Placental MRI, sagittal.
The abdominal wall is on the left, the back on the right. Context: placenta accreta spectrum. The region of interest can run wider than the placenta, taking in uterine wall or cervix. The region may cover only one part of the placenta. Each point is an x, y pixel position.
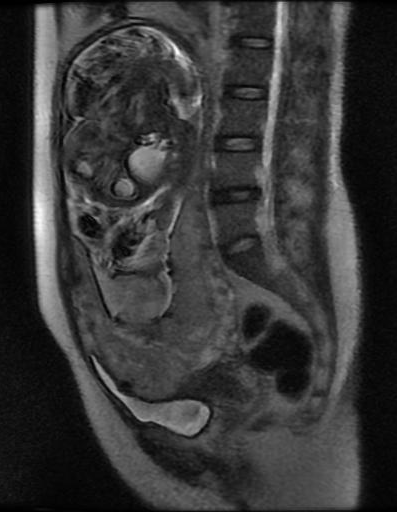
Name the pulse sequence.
Single-shot turbo spin echo (ssh-TSE).
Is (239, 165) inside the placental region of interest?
No, it lies outside the region.
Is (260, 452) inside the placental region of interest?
No, it lies outside the region.
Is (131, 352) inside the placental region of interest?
Yes, it is inside.